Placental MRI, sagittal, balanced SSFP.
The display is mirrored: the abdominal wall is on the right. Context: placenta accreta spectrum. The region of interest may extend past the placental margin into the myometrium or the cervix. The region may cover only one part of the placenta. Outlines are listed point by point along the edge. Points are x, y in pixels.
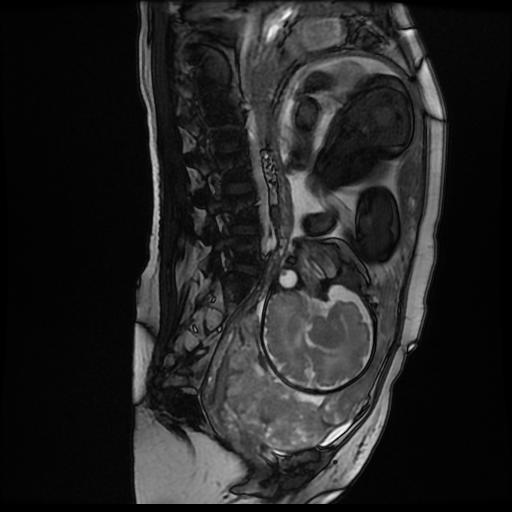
The region of interest for placenta accreta takes up about 5% of the picture's area.
Position of the region of interest for placenta accreta: outline 392,269 380,288 380,342 374,360 350,388 319,405 295,400 292,391 269,376 250,296 239,306 227,322 199,391 213,427 227,444 251,450 300,450 322,441 361,411 394,332 396,279.